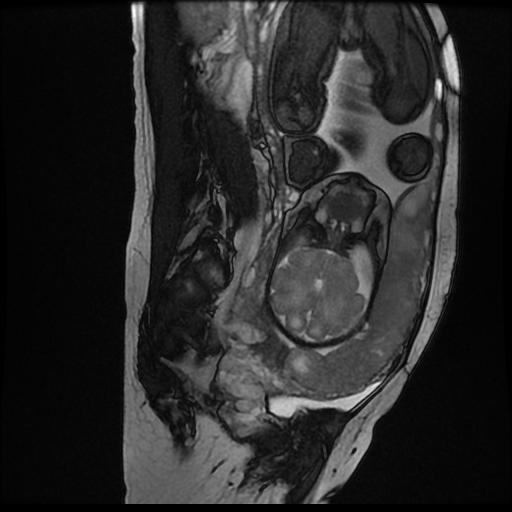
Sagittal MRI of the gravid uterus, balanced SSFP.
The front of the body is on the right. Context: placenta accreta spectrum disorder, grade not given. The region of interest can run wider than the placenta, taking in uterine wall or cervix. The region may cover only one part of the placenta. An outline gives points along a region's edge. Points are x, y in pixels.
Placental region of interest: outline 267,134 264,148 271,183 270,223 244,270 222,325 225,353 219,384 232,407 243,410 279,395 341,397 384,374 417,313 437,183 420,182 403,196 383,284 357,337 324,355 287,348 261,310 260,289 283,208 278,140.
Measurements: The region fills about 7% of the picture. From top to bottom the region covers roughly 55% of the picture.